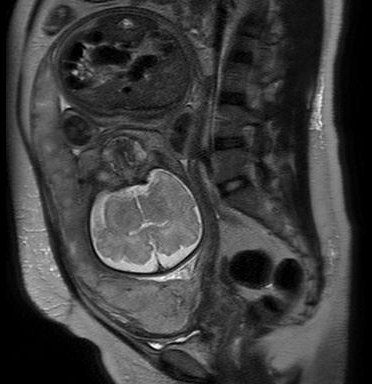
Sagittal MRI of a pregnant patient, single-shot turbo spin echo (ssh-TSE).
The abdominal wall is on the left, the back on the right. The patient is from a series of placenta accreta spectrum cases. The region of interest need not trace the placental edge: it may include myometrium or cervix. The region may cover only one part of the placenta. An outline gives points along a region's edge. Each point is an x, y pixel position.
The placenta accreta region of interest spans about 75% of the picture's height.
{"placenta accreta region of interest": "outline 49,46 57,119 75,164 78,220 95,260 114,276 131,280 184,280 198,269 205,239 213,230 215,277 225,291 239,296 242,310 231,332 193,328 170,337 141,335 95,304 70,274 32,141 32,92"}